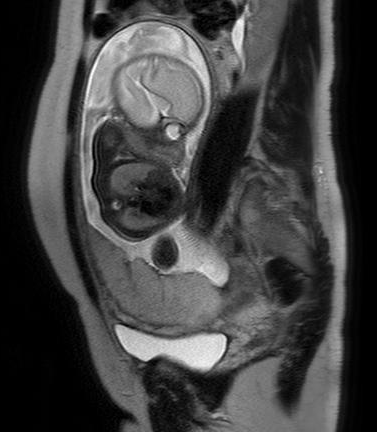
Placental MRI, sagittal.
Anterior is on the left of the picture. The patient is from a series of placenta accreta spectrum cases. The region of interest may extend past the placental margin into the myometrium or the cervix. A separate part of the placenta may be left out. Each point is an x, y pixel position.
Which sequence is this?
Single-shot turbo spin echo.
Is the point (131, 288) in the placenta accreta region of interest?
Yes, it is inside.
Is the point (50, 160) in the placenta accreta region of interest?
No, it is outside.
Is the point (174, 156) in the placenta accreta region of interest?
No.